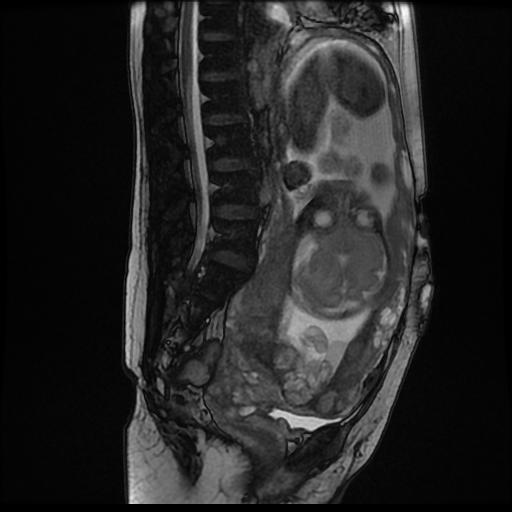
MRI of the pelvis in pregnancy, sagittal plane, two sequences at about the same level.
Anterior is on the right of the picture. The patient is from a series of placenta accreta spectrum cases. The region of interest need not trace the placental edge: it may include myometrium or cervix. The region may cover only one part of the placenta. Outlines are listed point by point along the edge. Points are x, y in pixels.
Image 1, balanced SSFP: placental region of interest, outline 399,186 385,290 334,374 310,393 294,368 294,349 280,342 292,218 288,200 274,190 260,259 226,308 206,394 214,418 241,417 270,406 300,416 335,418 351,406 403,317 409,199.
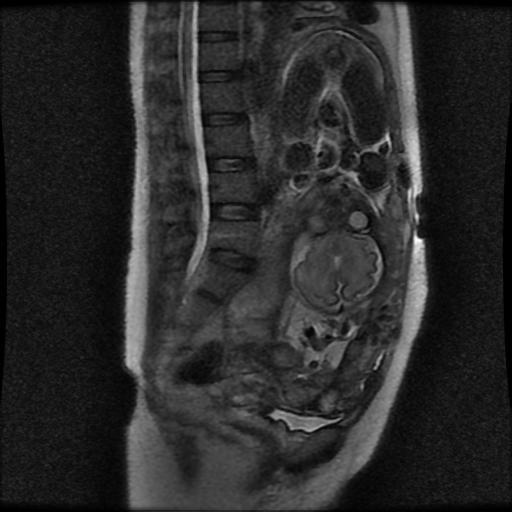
Image 2, single-shot turbo spin echo (ssh-TSE): region of interest, outline 392,193 379,217 391,267 366,305 356,337 338,369 323,369 301,383 293,376 298,356 278,337 292,212 285,204 270,215 261,259 245,286 226,305 226,356 221,378 225,405 280,406 320,416 341,416 353,407 360,380 377,358 394,319 404,266 402,214.